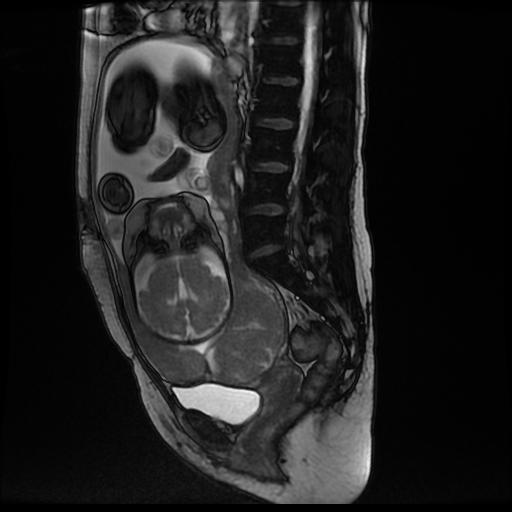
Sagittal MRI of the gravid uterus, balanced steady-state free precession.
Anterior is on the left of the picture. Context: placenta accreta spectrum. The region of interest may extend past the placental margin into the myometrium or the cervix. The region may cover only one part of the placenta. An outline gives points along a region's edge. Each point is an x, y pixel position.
{"placenta accreta region of interest": "outline (217, 61) (226, 66) (232, 82) (240, 127) (231, 172) (236, 184) (243, 264) (270, 283) (283, 300) (288, 326) (288, 358) (302, 376) (301, 389) (290, 403) (276, 401) (259, 389) (222, 380) (205, 380) (192, 386) (164, 380) (144, 355) (123, 303) (119, 270) (126, 271) (135, 315) (152, 334) (202, 356) (227, 329) (236, 302) (230, 245) (225, 218) (209, 172) (209, 159) (226, 140) (229, 120) (214, 78)"}
The region takes up about 6% of the picture's area.